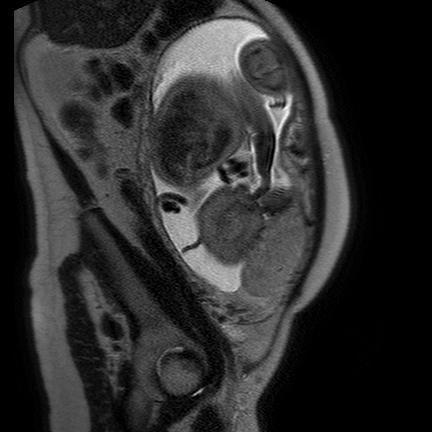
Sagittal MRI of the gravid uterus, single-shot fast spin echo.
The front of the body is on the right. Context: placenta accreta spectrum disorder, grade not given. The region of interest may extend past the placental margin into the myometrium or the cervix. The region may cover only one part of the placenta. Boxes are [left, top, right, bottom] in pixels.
Position of the region of interest for placenta accreta: box [243, 199, 310, 300].
- The region is at most about 45% as thick as it is long.